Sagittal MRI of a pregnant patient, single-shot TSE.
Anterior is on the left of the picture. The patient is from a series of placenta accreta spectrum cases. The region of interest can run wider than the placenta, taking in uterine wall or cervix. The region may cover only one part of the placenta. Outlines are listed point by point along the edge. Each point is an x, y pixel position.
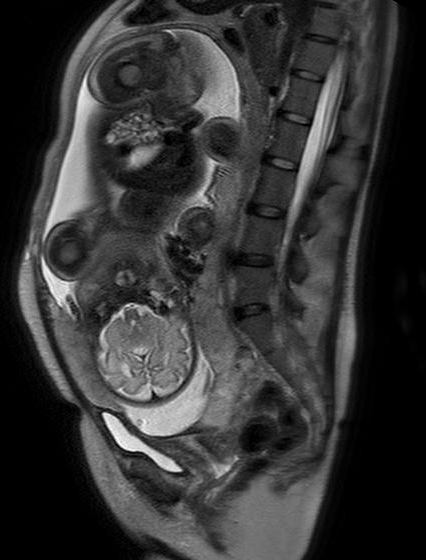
- The region of interest for placenta accreta is at most about 20% as thick as it is long.
Region of interest for placenta accreta: outline (54, 309) (61, 310) (89, 344) (95, 375) (123, 413) (106, 409) (89, 400) (80, 388) (56, 338).